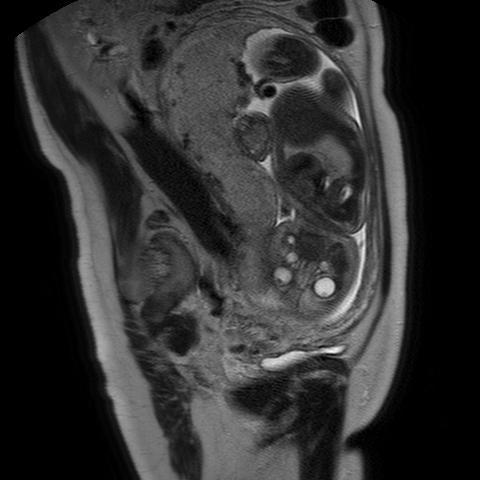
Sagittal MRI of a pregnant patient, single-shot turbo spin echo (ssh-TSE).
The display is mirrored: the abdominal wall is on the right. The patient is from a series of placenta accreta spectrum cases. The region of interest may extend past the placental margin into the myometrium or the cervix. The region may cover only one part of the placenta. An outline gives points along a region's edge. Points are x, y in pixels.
The region of interest for placenta accreta fills about 7% of the picture.
Region of interest for placenta accreta: outline 260,8 213,10 182,34 161,76 160,113 232,230 241,291 250,305 271,311 259,261 275,213 272,183 237,147 231,124 238,52 254,30 278,25 272,11.